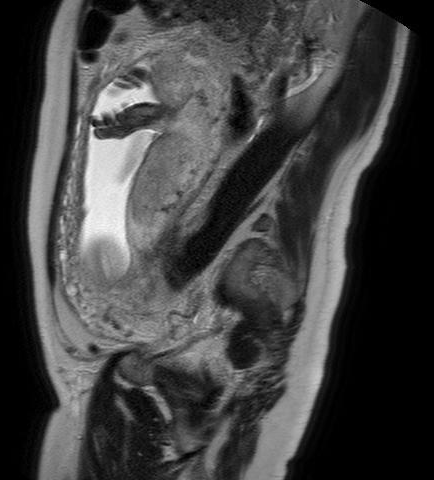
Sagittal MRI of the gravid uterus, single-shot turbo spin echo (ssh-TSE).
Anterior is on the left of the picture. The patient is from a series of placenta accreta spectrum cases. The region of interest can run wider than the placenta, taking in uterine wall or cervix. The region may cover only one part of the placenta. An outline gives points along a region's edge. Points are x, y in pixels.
Position of the placental region of interest: outline 194,44 223,54 230,70 228,104 212,169 151,261 133,254 126,208 148,153 175,113 160,99 152,53.
From top to bottom the region covers roughly 45% of the picture.